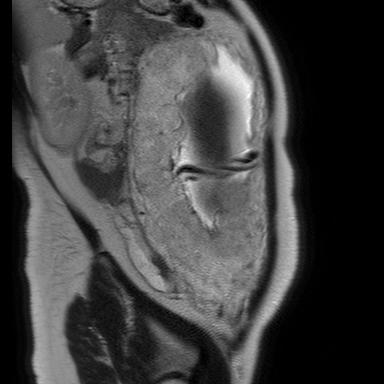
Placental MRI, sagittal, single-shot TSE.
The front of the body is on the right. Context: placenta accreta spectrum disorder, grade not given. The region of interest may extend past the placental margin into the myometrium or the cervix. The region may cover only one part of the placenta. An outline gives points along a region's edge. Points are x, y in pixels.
- The placental region of interest fills about 13% of the picture.
- It spans about 75% of the picture's height.
Placental region of interest: outline 200,34 165,38 137,58 126,179 139,221 167,265 169,289 225,324 239,314 261,270 269,221 259,172 250,180 243,218 212,228 200,222 187,203 174,171 181,137 174,95 214,63 215,42.